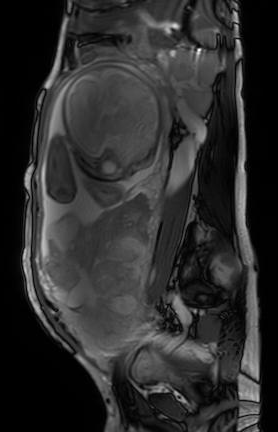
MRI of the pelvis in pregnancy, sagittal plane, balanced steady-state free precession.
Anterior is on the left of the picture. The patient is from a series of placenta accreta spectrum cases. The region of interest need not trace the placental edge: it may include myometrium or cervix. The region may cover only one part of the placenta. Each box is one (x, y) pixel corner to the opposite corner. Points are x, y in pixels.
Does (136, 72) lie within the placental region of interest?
No, it is outside.
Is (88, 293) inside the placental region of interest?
Yes.
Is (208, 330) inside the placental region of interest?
No, it is outside.
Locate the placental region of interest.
Placental region of interest: box (37, 177) to (166, 372).